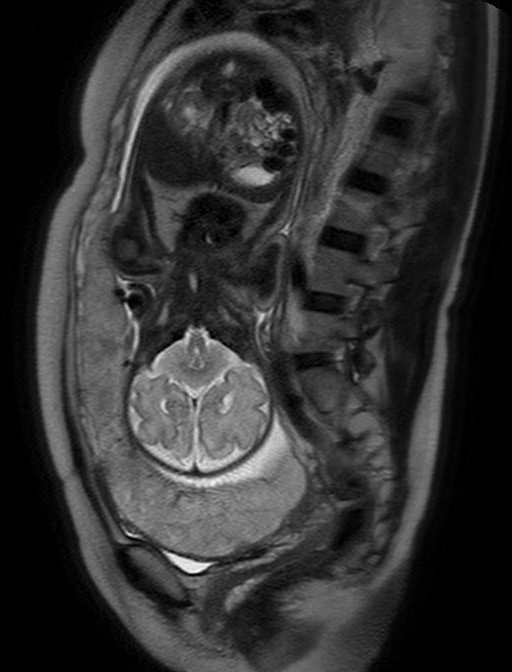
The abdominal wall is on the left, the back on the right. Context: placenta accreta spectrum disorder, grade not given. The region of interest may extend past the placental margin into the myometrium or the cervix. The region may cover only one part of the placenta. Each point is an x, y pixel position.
Sagittal MRI of the gravid uterus.
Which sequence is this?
Single-shot turbo spin echo (ssh-TSE).
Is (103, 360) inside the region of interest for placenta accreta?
Yes.
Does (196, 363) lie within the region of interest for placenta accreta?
No.